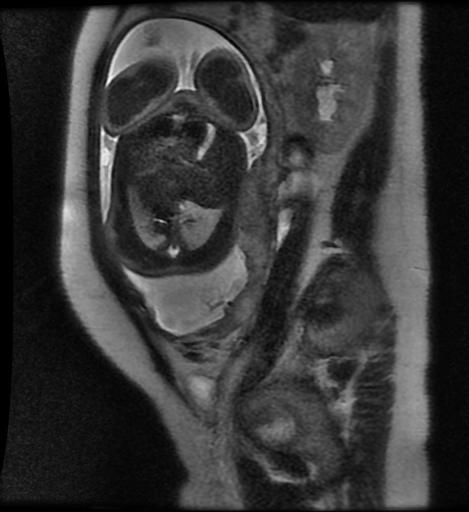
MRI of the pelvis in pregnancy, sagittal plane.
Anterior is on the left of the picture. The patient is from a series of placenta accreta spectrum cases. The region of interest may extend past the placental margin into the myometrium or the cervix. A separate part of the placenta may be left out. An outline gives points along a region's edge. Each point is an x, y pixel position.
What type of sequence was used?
Single-shot TSE.
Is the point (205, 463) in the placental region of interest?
No, it is outside.
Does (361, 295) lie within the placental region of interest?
No.
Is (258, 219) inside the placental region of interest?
Yes, it lies within the region.
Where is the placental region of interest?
Placental region of interest: outline 258,159 273,185 273,194 271,250 255,315 232,352 196,353 166,334 186,336 218,321 239,293 249,255 243,222 246,179.